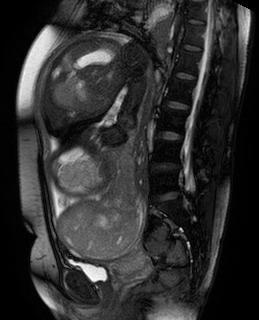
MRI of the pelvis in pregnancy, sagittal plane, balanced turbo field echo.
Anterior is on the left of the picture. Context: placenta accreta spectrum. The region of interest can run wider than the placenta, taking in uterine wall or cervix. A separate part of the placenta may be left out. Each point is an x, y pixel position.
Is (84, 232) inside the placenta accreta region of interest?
Yes, it is inside.
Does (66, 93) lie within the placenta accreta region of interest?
No, it lies outside the region.
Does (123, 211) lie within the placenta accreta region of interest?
Yes, it lies within the region.